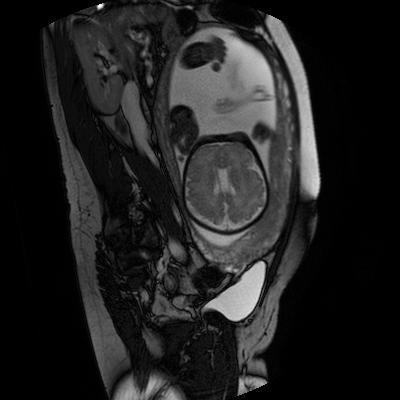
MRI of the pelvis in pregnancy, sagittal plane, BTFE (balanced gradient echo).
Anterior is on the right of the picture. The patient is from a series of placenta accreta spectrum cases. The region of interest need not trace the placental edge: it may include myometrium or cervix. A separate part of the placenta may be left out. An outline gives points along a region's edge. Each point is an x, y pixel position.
Region of interest for placenta accreta: outline (275, 58) (270, 61) (277, 84) (277, 116) (267, 212) (254, 229) (223, 247) (213, 246) (193, 228) (197, 245) (207, 259) (229, 273) (244, 269) (274, 248) (286, 219) (295, 155) (294, 121) (290, 86) (282, 65).
The region takes up about 3% of the picture's area. From top to bottom the region covers roughly 55% of the picture.